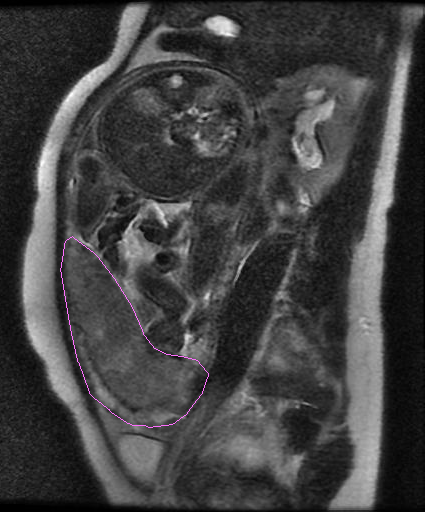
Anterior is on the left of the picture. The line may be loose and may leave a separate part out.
Sagittal MRI of a pregnant patient, single-shot turbo spin echo, with an outline drawn in.
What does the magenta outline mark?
The placental region of interest. It is at most about 35% as thick as it is long.